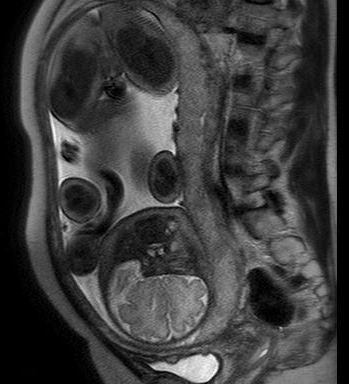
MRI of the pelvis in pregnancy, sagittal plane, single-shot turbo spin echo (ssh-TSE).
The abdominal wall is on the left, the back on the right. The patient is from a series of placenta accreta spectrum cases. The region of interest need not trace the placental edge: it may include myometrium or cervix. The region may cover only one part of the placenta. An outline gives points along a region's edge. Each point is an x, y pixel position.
- The region of interest for placenta accreta is at most about 15% as thick as it is long.
Region of interest for placenta accreta: outline 165,8 181,14 200,34 221,85 211,172 213,193 241,250 243,275 235,313 248,315 275,335 272,354 256,366 235,367 224,351 189,344 216,293 209,254 184,192 176,140 181,56 165,22.